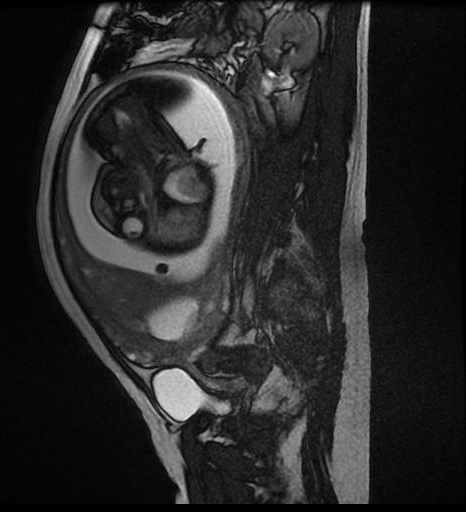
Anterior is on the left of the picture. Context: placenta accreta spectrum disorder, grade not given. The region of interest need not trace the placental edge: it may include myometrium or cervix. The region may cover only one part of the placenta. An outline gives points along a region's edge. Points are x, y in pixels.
Placental MRI, sagittal, BTFE (balanced gradient echo).
- The region of interest for placenta accreta spans about 30% of the picture's height.
- It takes up about 5% of the picture's area.
Region of interest for placenta accreta: outline 66,204 71,230 91,257 102,265 164,279 171,285 169,296 141,318 158,339 182,340 196,333 201,304 189,297 173,296 173,288 204,281 230,236 228,316 203,352 175,365 142,365 107,335 80,298 64,264 56,228 57,212.